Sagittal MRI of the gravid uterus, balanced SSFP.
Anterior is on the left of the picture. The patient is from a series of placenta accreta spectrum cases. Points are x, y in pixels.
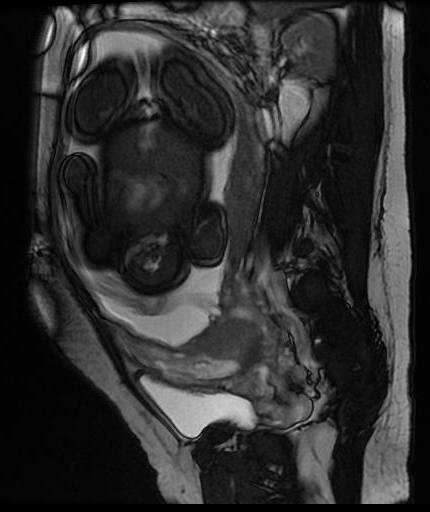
Maternal kidney: (283, 40) and (293, 103).
Paraspinal muscle: (352, 124) and (346, 185).
Iliopsoas muscle: (312, 150).
Fetal trunk: (124, 156).
Placenta: (241, 218).
Gluteal muscle: (347, 333).
Maternal bladder: (190, 414).